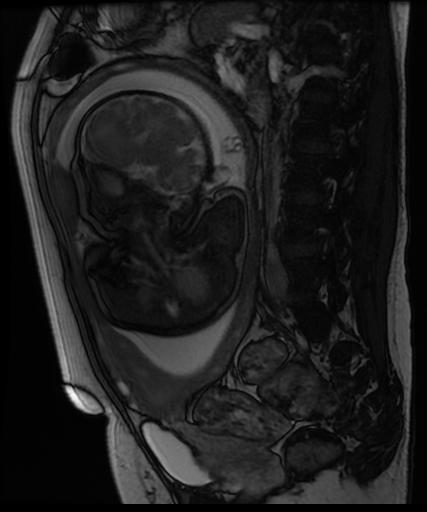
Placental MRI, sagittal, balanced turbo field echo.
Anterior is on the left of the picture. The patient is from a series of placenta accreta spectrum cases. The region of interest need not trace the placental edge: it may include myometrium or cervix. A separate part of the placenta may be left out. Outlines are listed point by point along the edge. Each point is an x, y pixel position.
Placental region of interest: outline 44,162 53,163 69,173 76,209 73,224 75,249 83,276 107,325 156,373 185,377 205,374 202,383 187,400 183,416 175,421 160,422 127,406 107,372 78,301 65,246 66,235 51,200.
At its thickest the region measures about 15% of its long extent. It spans about 50% of the picture's height.